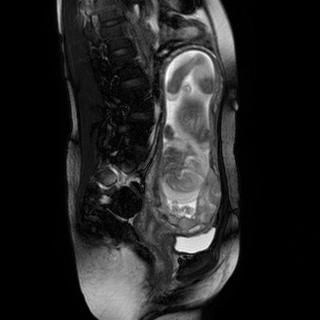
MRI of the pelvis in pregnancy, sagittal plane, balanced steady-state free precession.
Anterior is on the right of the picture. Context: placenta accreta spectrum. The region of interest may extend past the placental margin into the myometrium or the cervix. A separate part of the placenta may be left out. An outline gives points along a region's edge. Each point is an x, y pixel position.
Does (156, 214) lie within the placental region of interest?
Yes, it lies within the region.
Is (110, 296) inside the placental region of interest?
No, it lies outside the region.
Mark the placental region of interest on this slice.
Placental region of interest: outline 156,146 145,177 143,208 136,217 136,224 145,241 158,249 168,250 173,246 174,235 188,237 201,234 211,227 219,209 220,182 216,169 211,165 194,215 190,218 177,217 169,212 165,197 159,189 161,152.